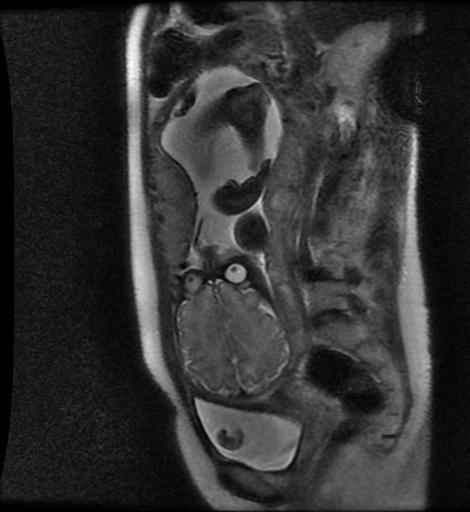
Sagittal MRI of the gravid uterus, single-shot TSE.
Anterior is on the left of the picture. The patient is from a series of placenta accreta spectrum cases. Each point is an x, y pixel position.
{"maternal bowel": "(219, 50)", "fetal limb": "(240, 107)", "amniotic fluid": "(228, 157)", "fetal brain": "(205, 347)", "cervix": "(287, 404)"}